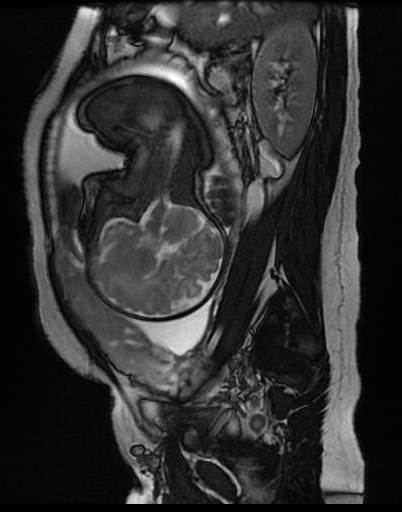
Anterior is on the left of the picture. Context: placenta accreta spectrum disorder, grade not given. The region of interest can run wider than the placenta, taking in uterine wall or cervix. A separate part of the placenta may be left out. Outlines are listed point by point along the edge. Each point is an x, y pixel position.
Sagittal MRI of a pregnant patient, balanced steady-state free precession.
The placental region of interest is at most about 20% as thick as it is long.
Position of the placental region of interest: outline 59,237 101,307 131,324 152,347 184,356 202,346 214,372 193,396 174,400 132,384 130,374 116,369 91,340 55,274.